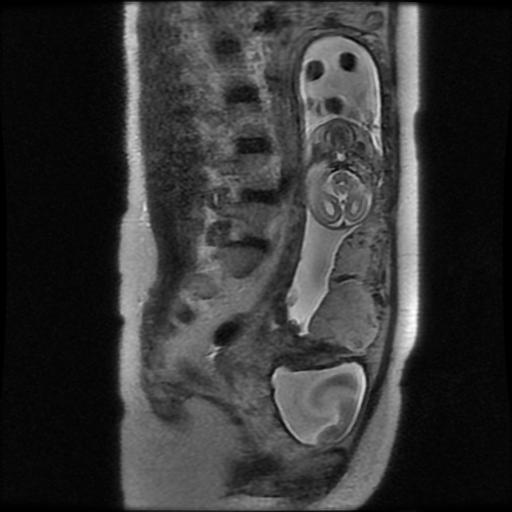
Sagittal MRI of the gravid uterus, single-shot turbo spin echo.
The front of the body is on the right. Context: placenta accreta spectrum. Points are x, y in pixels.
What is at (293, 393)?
Maternal bladder.
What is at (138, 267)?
Subcutaneous fat.
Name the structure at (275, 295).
Myometrium.